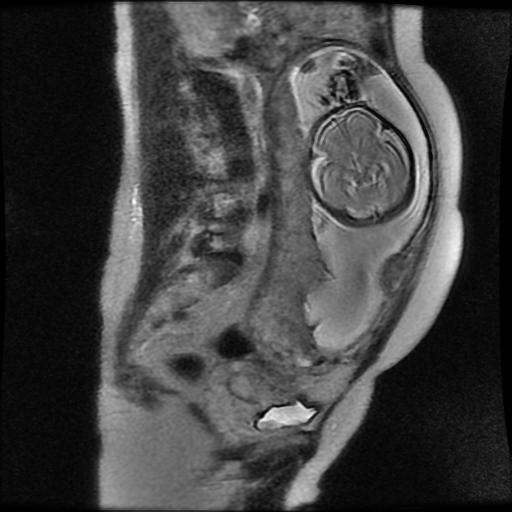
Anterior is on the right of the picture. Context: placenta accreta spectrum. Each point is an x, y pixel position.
Sagittal MRI of the gravid uterus, single-shot turbo spin echo (ssh-TSE).
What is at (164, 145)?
Paraspinal muscle.
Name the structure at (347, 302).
Amniotic fluid.
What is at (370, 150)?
Fetal brain.
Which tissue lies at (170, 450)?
Gluteal muscle.